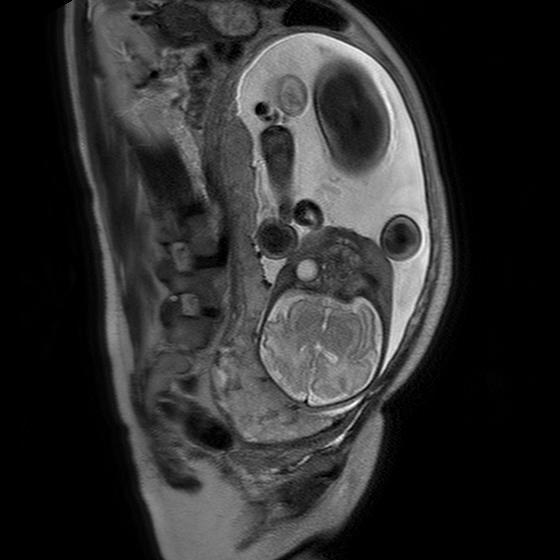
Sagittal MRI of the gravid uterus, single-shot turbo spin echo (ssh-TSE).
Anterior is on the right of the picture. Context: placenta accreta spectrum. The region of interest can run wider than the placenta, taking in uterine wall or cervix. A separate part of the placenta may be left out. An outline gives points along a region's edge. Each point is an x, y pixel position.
At its thickest the region of interest for placenta accreta measures about 20% of its long extent. It fills about 5% of the picture.
Position of the region of interest for placenta accreta: outline 237,117 225,120 212,142 231,213 236,292 215,360 213,384 238,443 231,458 258,476 279,464 292,464 336,438 350,414 331,418 291,408 272,393 252,353 251,331 265,282 247,238 253,222 253,174 250,139.